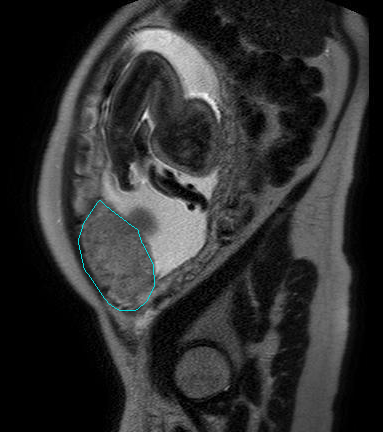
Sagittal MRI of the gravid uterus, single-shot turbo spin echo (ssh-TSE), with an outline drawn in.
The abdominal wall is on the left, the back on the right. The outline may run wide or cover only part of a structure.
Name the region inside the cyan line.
The placental region of interest. It spans about 25% of the picture's height. At its thickest the region measures about 55% of its long extent.